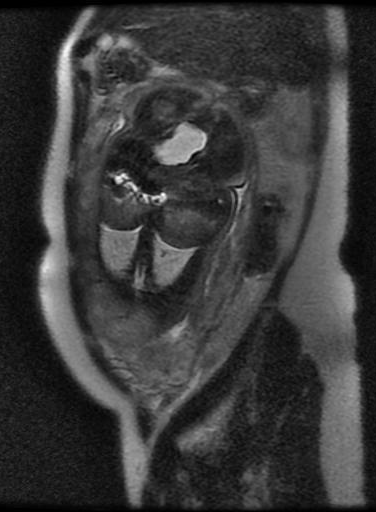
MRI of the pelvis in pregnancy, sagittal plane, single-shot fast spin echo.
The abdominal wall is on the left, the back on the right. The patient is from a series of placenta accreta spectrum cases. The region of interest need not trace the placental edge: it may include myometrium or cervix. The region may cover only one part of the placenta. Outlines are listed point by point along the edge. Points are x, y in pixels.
Region of interest for placenta accreta: outline 229,277 234,278 222,308 203,339 199,354 184,379 164,386 124,376 101,340 133,347 160,349 176,337 198,313 211,290.
- The region takes up about 2% of the picture's area.